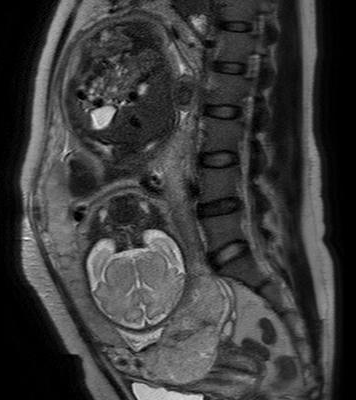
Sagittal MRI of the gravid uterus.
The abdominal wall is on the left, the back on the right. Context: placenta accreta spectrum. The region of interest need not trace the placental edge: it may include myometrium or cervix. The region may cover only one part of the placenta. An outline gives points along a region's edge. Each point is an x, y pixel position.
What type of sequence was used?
Single-shot turbo spin echo.
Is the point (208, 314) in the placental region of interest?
Yes, it lies within the region.
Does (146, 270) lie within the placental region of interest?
No, it lies outside the region.
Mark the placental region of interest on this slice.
Placental region of interest: outline 189,117 193,134 186,195 201,257 216,274 227,280 232,290 234,320 227,340 229,344 234,351 254,358 262,373 247,394 231,396 195,391 150,381 115,365 68,297 36,225 35,180 48,159 58,158 62,168 62,200 78,243 88,301 128,351 145,350 178,318 191,286 189,244 170,207 168,174 173,146.